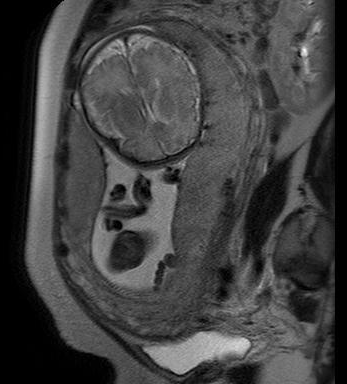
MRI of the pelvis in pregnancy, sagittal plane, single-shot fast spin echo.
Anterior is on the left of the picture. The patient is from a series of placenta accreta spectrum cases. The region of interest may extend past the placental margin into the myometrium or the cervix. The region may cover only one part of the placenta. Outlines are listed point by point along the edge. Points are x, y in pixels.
The region of interest for placenta accreta is at most about 20% as thick as it is long. From top to bottom the region covers roughly 80% of the picture.
{"region of interest for placenta accreta": "outline (160, 17) (201, 30) (241, 59) (258, 98) (262, 131) (239, 214) (219, 259) (206, 321) (190, 331) (172, 285) (172, 273) (180, 266) (175, 216) (188, 161) (207, 138) (209, 82) (201, 55) (156, 29)"}